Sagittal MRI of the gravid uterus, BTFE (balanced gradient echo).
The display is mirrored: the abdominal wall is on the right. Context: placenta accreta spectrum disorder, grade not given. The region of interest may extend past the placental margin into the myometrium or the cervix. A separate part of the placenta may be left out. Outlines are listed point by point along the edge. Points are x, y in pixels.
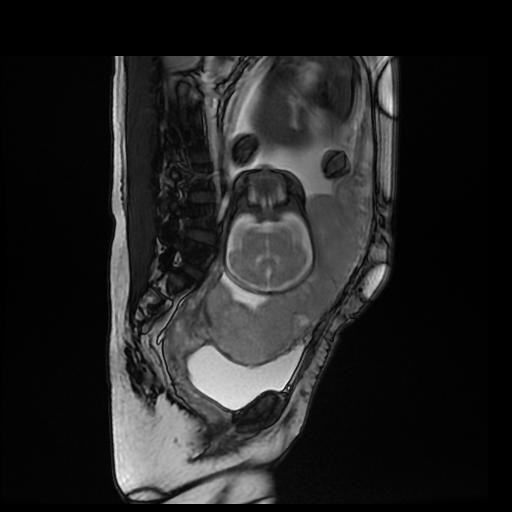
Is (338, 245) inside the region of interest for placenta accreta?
Yes, it lies within the region.
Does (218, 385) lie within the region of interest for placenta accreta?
No, it lies outside the region.
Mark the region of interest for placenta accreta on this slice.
Region of interest for placenta accreta: outline 368,130 353,171 334,192 309,199 316,245 310,281 249,312 228,301 214,268 165,326 163,351 171,368 208,343 249,368 270,362 301,343 341,297 363,259 373,218.